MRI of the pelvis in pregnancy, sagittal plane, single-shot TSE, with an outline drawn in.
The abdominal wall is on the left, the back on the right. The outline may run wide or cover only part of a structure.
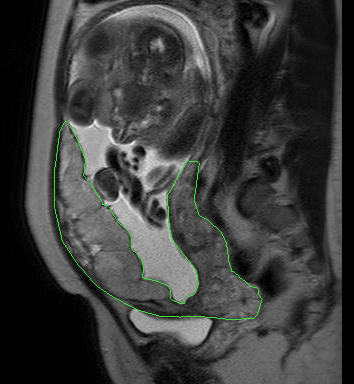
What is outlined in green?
The placental region of interest. It takes up about 11% of the picture's area. It spans about 50% of the picture's height.